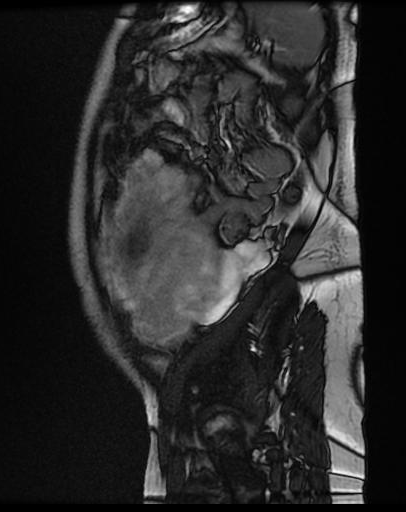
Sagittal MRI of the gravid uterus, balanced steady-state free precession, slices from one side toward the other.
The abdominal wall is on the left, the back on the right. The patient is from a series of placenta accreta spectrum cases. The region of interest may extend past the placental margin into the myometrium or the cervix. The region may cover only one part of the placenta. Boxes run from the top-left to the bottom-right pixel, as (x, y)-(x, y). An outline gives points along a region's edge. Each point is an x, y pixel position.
Image 1: placenta accreta region of interest, box (129, 202)-(216, 346).
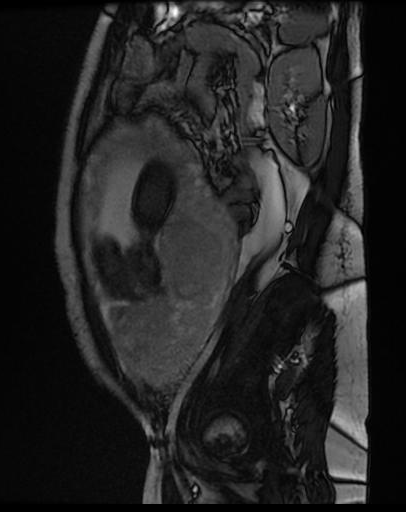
Image 2: region of interest, outline (188, 163) (204, 176) (237, 233) (238, 263) (201, 352) (164, 389) (138, 382) (127, 369) (107, 325) (106, 303) (135, 302) (162, 288) (167, 258) (160, 234) (176, 214).
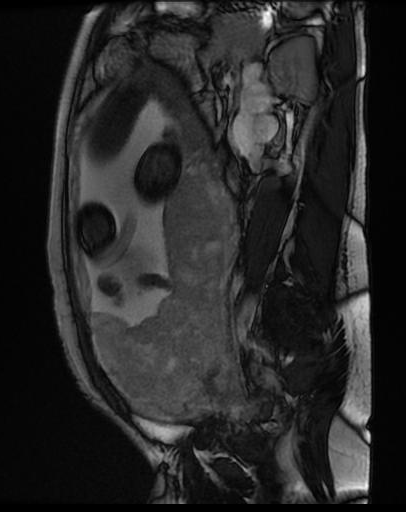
Image 3: region of interest, outline (197, 128) (216, 150) (239, 217) (228, 291) (239, 399) (228, 416) (215, 411) (180, 425) (129, 409) (93, 351) (89, 321) (90, 307) (138, 326) (170, 296) (165, 207).
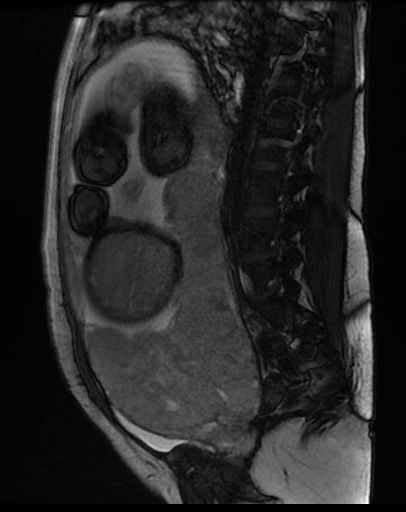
Image 4: region of interest, outline (204, 76) (225, 121) (219, 224) (260, 392) (256, 442) (230, 454) (126, 420) (105, 397) (87, 349) (88, 329) (109, 327) (134, 339) (161, 332) (174, 315) (188, 268) (168, 185) (192, 165).
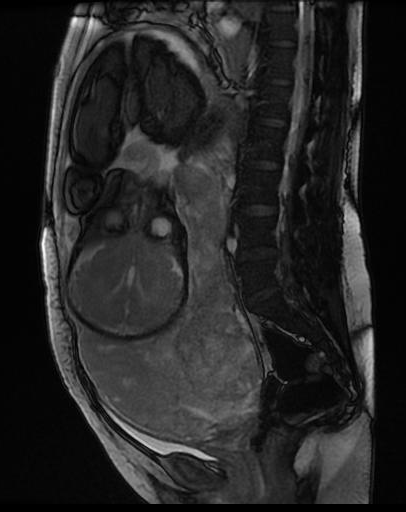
Image 5: region of interest, outline (175, 160) (204, 162) (224, 180) (230, 263) (261, 366) (257, 409) (242, 447) (168, 441) (127, 422) (97, 393) (79, 349) (78, 328) (142, 345) (169, 334) (183, 318) (192, 289) (190, 238) (174, 203).
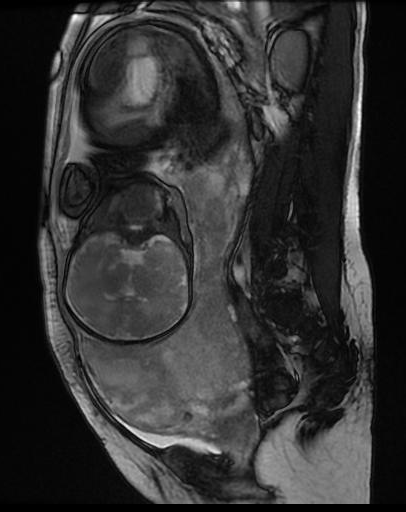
Image 6: region of interest, outline (235, 156) (255, 168) (224, 280) (243, 344) (256, 429) (248, 442) (234, 445) (159, 435) (128, 422) (94, 391) (75, 332) (111, 349) (144, 352) (188, 324) (202, 273) (201, 245) (187, 194) (172, 170) (215, 167).
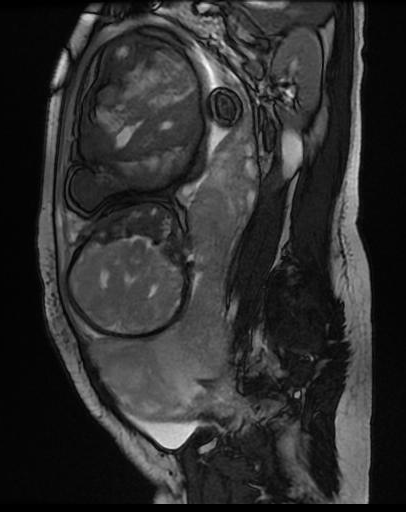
Image 7: region of interest, outline (247, 116) (255, 128) (255, 202) (239, 234) (224, 310) (234, 390) (228, 406) (213, 416) (155, 423) (114, 397) (87, 346) (95, 337) (157, 340) (182, 316) (200, 276) (190, 225) (193, 201) (222, 143).
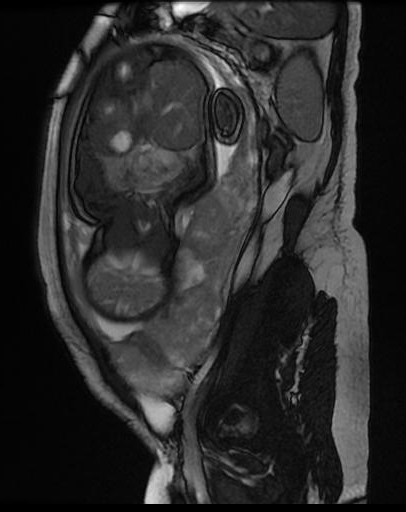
Image 8: region of interest, outline (253, 133) (258, 199) (213, 339) (184, 393) (171, 400) (147, 396) (115, 368) (104, 343) (127, 339) (177, 293) (188, 227).
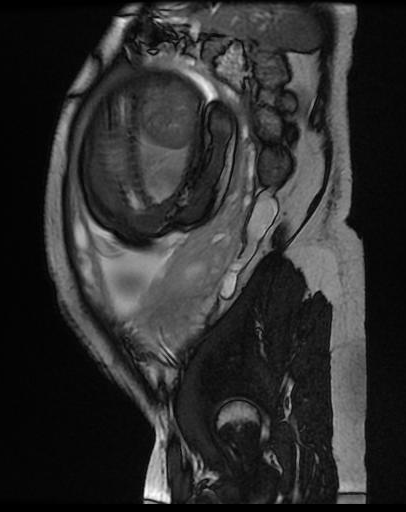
Image 9: region of interest, outline (245, 147) (251, 149) (253, 181) (237, 251) (190, 337) (174, 348) (148, 344) (126, 317) (140, 305) (166, 255) (216, 211).